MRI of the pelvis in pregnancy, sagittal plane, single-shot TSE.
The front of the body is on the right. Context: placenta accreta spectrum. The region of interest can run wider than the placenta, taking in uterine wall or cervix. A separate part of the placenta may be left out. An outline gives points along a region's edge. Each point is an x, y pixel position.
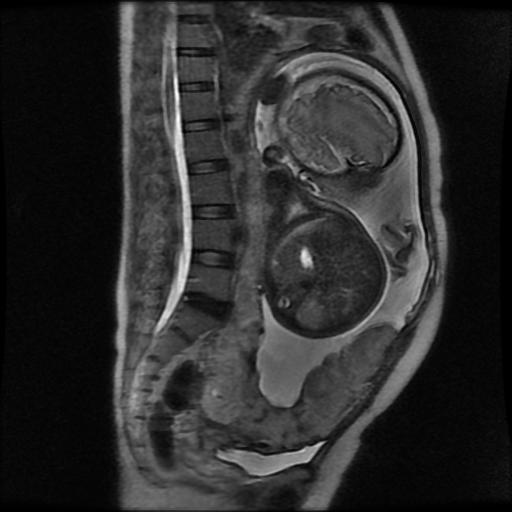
Measurements: The region of interest for placenta accreta spans about 65% of the picture's height. It takes up about 7% of the picture's area.
Position of the region of interest for placenta accreta: outline 247,124 242,194 246,227 228,313 217,334 201,349 203,417 198,429 229,445 273,454 311,445 332,430 386,361 397,331 391,325 370,330 343,352 340,360 334,355 327,357 324,367 309,379 298,406 290,410 269,408 252,372 262,325 265,173.